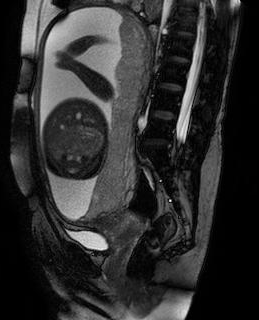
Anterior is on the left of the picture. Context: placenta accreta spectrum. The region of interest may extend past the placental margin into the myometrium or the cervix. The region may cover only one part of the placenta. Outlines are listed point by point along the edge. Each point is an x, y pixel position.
Sagittal MRI of the gravid uterus, balanced SSFP.
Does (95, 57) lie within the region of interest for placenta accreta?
No.
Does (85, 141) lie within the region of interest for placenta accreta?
No, it is outside.
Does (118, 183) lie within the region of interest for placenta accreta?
Yes.
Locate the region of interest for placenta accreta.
Region of interest for placenta accreta: outline (127, 11) (141, 21) (150, 40) (153, 58) (143, 107) (137, 121) (135, 185) (127, 204) (132, 213) (143, 219) (144, 225) (139, 237) (126, 248) (97, 229) (75, 223) (86, 215) (98, 178) (110, 155) (114, 103) (121, 94) (118, 77) (123, 57) (120, 27).